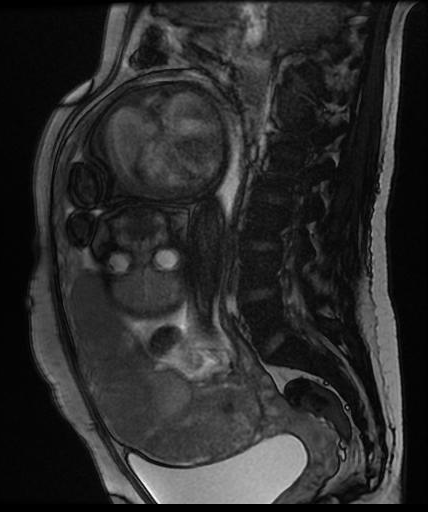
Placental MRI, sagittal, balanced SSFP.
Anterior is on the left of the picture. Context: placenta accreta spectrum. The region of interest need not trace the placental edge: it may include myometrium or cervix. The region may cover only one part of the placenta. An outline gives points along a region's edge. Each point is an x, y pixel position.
The placenta accreta region of interest takes up about 10% of the picture's area. It spans about 40% of the picture's height.
Placenta accreta region of interest: outline (82, 270) (96, 271) (120, 328) (146, 359) (159, 371) (175, 367) (199, 390) (238, 374) (238, 331) (292, 410) (329, 428) (318, 450) (307, 458) (305, 442) (281, 431) (199, 465) (126, 449) (84, 385) (67, 326).